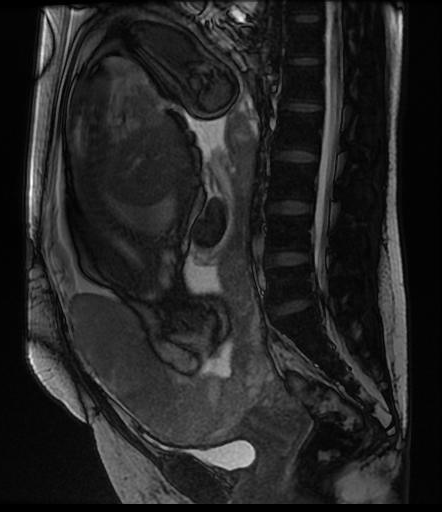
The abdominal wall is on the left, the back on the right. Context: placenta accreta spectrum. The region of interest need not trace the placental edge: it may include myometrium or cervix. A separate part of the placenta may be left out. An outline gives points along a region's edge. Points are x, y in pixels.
MRI of the pelvis in pregnancy, sagittal plane, BTFE (balanced gradient echo).
Placental region of interest: outline 233,112 255,146 248,246 268,355 306,421 285,456 248,440 206,448 158,440 88,365 69,316 71,297 100,296 137,319 155,356 179,374 225,376 232,341 219,277 236,215 225,127.
The region fills about 11% of the picture.